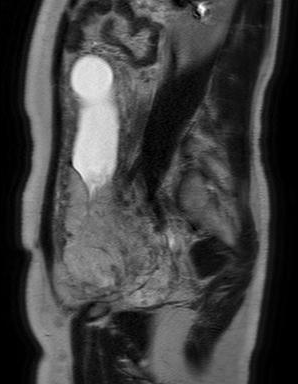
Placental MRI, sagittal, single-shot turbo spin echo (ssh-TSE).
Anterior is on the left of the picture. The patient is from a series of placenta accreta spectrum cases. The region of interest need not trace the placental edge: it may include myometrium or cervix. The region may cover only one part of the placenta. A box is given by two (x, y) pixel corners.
- From top to bottom the placental region of interest covers roughly 35% of the picture.
- At its thickest the region measures about 65% of its long extent.
Placental region of interest: box (54, 163)-(166, 300).